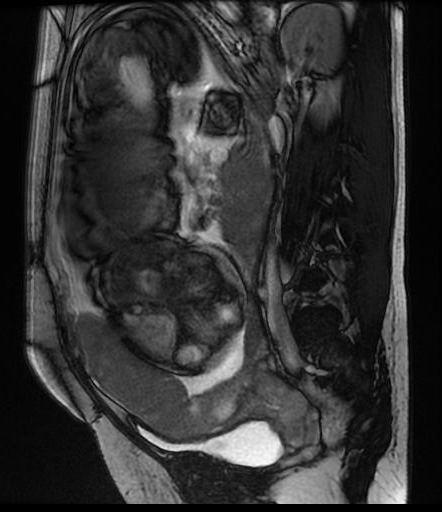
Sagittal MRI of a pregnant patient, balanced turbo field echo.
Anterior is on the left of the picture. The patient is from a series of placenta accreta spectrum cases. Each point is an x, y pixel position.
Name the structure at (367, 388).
Gluteal muscle.
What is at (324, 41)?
Maternal kidney.
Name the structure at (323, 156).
Iliopsoas muscle.
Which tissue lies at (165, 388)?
Placenta.
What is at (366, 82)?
Paraspinal muscle.